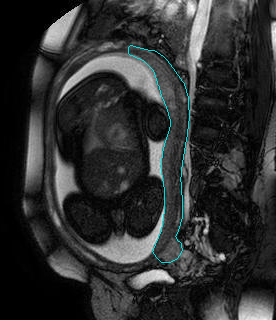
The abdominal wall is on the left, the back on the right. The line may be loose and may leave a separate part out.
Sagittal MRI of a pregnant patient, balanced SSFP, with an outline drawn in.
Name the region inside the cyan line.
The placenta accreta region of interest. It spans about 65% of the picture's height. It is at most about 10% as thick as it is long.